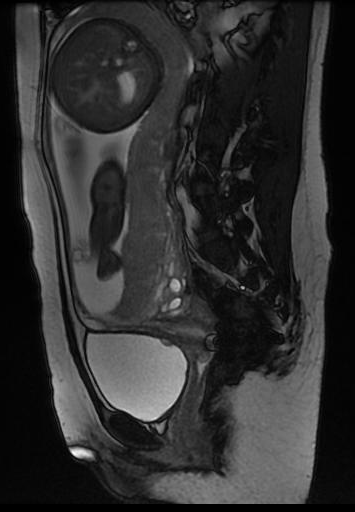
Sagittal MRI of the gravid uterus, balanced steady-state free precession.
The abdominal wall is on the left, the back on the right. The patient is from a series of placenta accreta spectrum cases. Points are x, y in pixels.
Position of the fetal trunk: (61, 76).
Position of the amniotic fluid: (75, 152) and (98, 296).
Position of the fetal limb: (107, 217).
Position of the placenta: (152, 249).
Position of the rectum or sigmoid colon: (244, 342).
Position of the maternal bladder: (149, 382).